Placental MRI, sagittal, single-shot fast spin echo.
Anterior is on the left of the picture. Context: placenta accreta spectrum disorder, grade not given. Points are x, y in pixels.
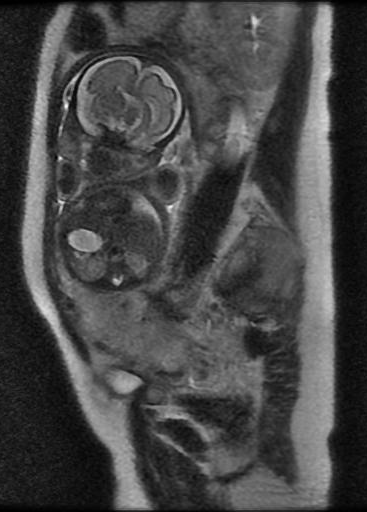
Position of the maternal bowel: (87, 34).
Position of the paraspinal muscle: (286, 112).
Position of the fetal trunk: (146, 241).
Position of the hip bone: (257, 343).
Position of the hip or thigh muscle: (170, 467).